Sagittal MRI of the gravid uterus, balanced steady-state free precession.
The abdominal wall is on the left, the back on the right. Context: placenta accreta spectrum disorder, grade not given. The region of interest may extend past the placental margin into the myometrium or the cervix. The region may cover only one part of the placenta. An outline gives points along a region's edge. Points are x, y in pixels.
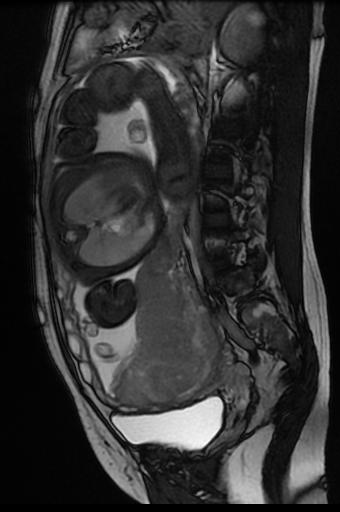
Position of the placental region of interest: outline (172, 219) (197, 292) (222, 328) (220, 369) (201, 394) (179, 406) (115, 408) (137, 352) (138, 273).
The region takes up about 7% of the picture's area. At its thickest the region measures about 45% of its long extent.